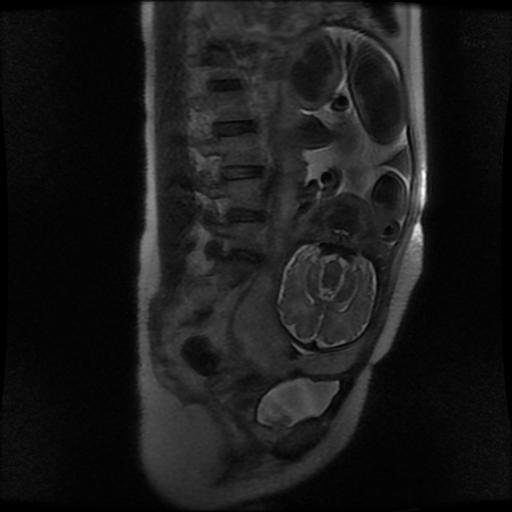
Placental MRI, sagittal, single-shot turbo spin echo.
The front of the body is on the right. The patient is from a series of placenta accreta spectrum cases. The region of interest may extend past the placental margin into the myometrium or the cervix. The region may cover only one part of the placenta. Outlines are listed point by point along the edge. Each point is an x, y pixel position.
Region of interest for placenta accreta: outline 284,89 273,123 278,184 271,204 274,237 270,255 254,276 231,325 241,365 218,372 210,384 222,407 232,410 249,409 262,391 291,376 348,373 363,353 366,335 350,351 319,356 297,352 277,328 271,296 304,163 283,136 297,109.
The region fills about 4% of the picture. It spans about 65% of the picture's height.